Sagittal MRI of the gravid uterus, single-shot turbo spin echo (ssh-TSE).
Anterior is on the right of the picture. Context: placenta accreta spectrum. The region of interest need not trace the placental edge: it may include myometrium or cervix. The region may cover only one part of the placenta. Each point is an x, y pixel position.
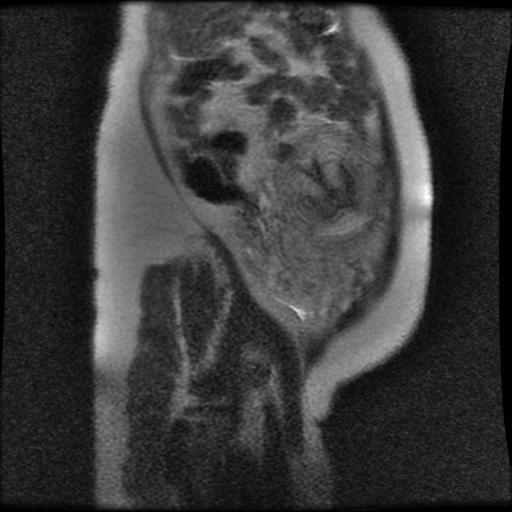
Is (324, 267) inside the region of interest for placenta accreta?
Yes.
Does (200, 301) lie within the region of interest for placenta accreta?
No.